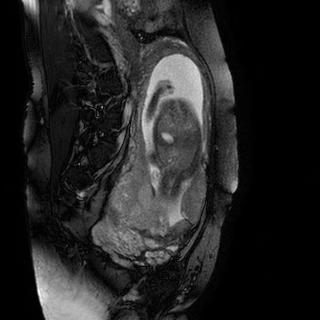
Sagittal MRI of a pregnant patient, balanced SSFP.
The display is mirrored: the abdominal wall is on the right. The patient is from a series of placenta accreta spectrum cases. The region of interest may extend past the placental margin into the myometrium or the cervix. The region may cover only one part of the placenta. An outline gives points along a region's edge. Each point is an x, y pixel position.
Region of interest for placenta accreta: outline 137,124 118,178 106,198 103,216 91,229 99,247 119,250 125,256 162,249 169,242 186,244 196,228 206,191 205,167 183,196 184,218 169,226 167,211 154,200.
- The region fills about 7% of the picture.